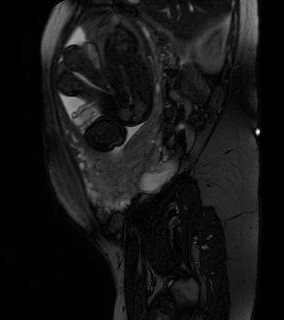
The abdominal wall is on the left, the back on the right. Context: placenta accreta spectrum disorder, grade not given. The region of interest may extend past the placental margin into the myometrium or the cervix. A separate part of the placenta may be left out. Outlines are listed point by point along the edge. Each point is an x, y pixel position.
Sagittal MRI of the gravid uterus, BTFE (balanced gradient echo).
- From top to bottom the placenta accreta region of interest covers roughly 35% of the picture.
- It takes up about 5% of the picture's area.
Placenta accreta region of interest: outline (160, 92) (154, 163) (139, 176) (128, 203) (118, 210) (98, 207) (89, 197) (73, 151) (75, 135) (103, 155) (117, 153) (149, 118).